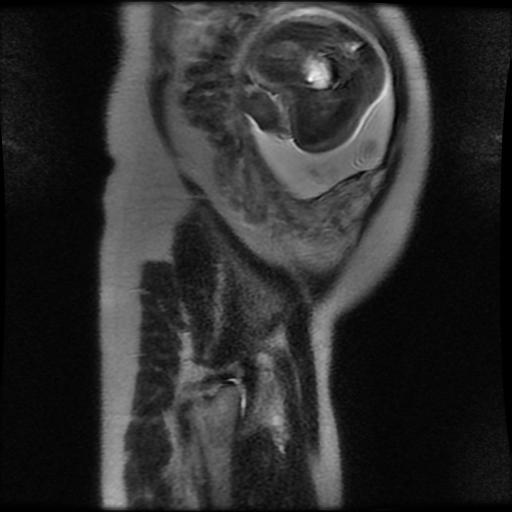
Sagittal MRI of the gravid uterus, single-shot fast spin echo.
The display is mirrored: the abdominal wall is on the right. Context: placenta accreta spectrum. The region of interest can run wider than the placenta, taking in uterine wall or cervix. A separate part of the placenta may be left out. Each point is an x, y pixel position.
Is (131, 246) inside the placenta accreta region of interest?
No.
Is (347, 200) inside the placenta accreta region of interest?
Yes, it is inside.
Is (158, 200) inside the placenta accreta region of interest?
No.